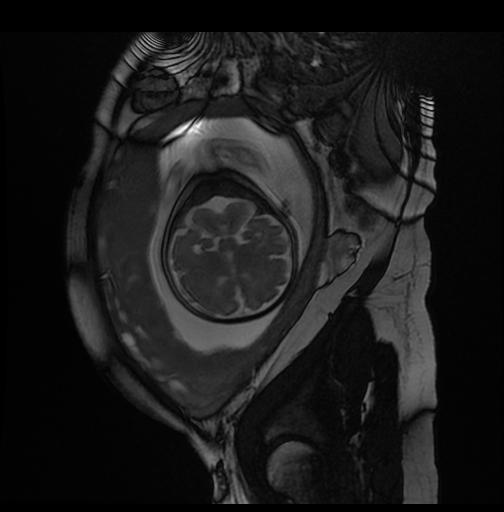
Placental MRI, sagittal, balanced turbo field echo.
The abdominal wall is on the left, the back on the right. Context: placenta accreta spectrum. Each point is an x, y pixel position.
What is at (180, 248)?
Fetal brain.
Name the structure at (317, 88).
Maternal bowel.
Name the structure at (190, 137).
Amniotic fluid.
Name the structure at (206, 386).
Placenta.
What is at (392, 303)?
Subcutaneous fat.